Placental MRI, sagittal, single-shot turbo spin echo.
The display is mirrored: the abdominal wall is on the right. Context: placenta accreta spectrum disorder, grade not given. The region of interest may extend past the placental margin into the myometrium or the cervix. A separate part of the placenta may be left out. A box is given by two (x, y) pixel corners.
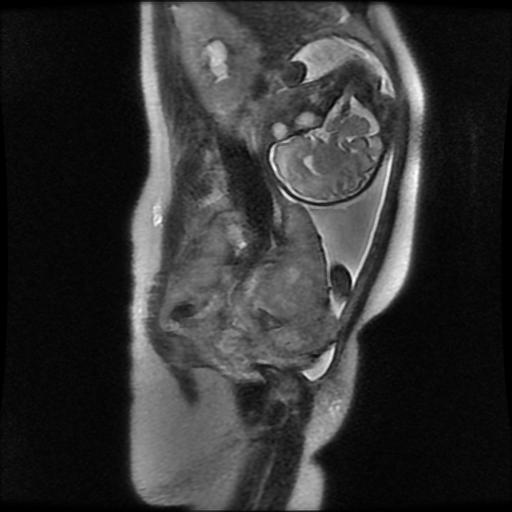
The placenta accreta region of interest takes up about 4% of the picture's area. At its thickest the region measures about 55% of its long extent.
Placenta accreta region of interest: box (235, 197)-(336, 371).